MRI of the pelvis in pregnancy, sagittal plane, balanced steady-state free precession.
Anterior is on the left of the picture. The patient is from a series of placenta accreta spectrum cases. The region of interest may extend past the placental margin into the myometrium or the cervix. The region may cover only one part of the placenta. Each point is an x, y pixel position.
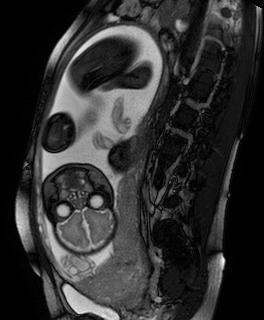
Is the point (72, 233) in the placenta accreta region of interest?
No.
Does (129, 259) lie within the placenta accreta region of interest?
Yes, it is inside.
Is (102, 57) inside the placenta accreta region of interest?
No.